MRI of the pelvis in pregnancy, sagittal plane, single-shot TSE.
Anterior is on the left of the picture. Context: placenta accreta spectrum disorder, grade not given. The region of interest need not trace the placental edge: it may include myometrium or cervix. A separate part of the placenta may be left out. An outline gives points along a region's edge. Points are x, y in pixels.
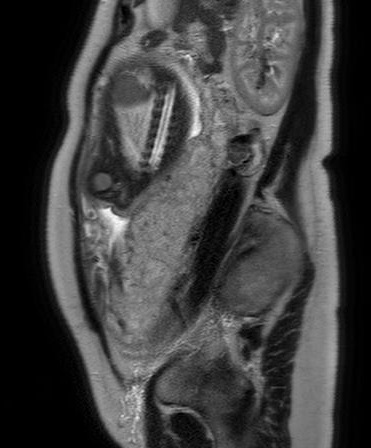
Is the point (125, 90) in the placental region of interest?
No, it lies outside the region.
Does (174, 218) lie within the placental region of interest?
Yes, it is inside.
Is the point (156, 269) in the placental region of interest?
Yes, it is inside.
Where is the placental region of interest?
Placental region of interest: outline (215, 85) (224, 109) (224, 146) (195, 246) (155, 349) (124, 352) (107, 330) (103, 309) (114, 245) (133, 235) (133, 216) (163, 192) (176, 162) (202, 131).